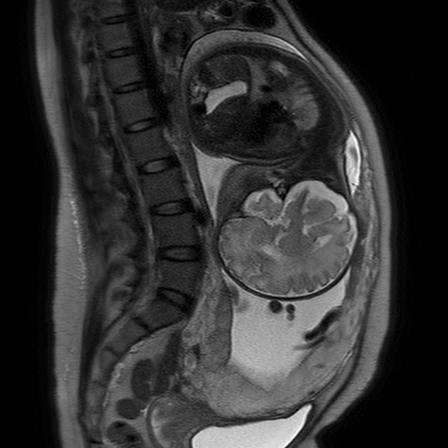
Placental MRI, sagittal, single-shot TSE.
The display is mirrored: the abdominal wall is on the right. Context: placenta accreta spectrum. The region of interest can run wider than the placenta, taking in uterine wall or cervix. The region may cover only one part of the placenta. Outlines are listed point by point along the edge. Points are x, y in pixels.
Placental region of interest: outline (364, 186) (357, 188) (356, 193) (362, 230) (346, 309) (323, 340) (271, 394) (256, 391) (238, 376) (221, 370) (228, 353) (230, 299) (219, 270) (207, 258) (202, 268) (199, 300) (182, 335) (178, 391) (152, 403) (150, 418) (156, 437) (178, 438) (204, 424) (278, 416) (314, 400) (330, 386) (355, 345) (380, 256) (374, 197).
Measurements: The region fills about 8% of the picture.